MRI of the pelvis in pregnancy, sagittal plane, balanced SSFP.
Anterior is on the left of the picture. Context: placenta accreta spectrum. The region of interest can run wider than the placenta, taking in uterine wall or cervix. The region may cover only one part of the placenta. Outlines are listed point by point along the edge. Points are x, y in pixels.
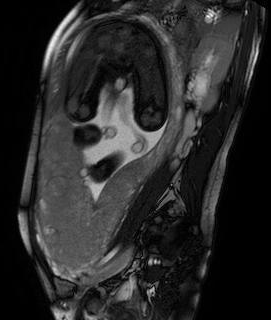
Placenta accreta region of interest: outline (57, 113) (69, 116) (74, 142) (82, 153) (79, 177) (95, 206) (99, 192) (111, 178) (154, 147) (143, 184) (117, 232) (90, 273) (78, 282) (58, 278) (52, 270) (39, 246) (34, 218) (41, 142).
Measurements: The region spans about 55% of the picture's height. It fills about 12% of the picture.